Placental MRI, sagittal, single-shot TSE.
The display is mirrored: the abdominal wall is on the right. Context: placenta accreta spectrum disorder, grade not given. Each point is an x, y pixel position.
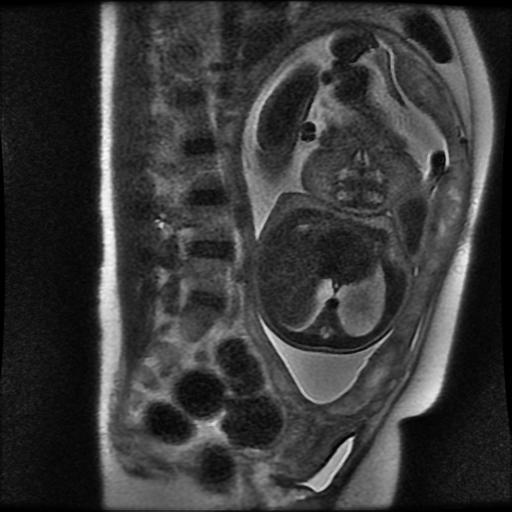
Position of the maternal bowel: (260, 40).
Position of the fetal limb: (280, 125).
Position of the fetal trunk: (344, 145).
Position of the placenta: (454, 194).
Position of the fetal brain: (340, 253).
Position of the amniotic fluid: (325, 374).
Position of the rectum or sigmoid colon: (216, 470).